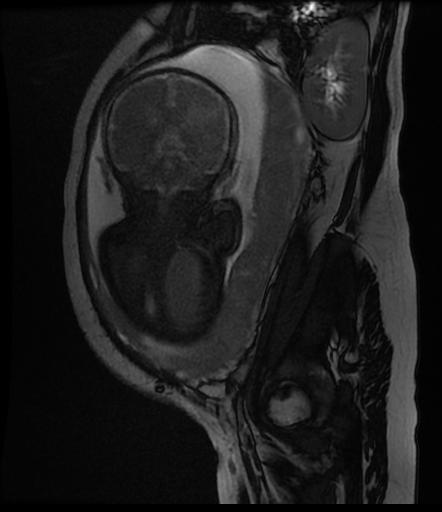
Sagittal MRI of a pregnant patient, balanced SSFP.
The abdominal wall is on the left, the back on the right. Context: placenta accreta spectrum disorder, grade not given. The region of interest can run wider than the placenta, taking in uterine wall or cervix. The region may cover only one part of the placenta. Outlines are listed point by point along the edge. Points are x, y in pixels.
The placental region of interest takes up about 6% of the picture's area.
{"placental region of interest": "outline 263,60 290,85 312,142 311,170 274,263 252,338 233,369 220,379 193,385 162,372 104,326 99,289 127,331 147,345 192,354 206,343 220,320 234,267 256,233 268,120"}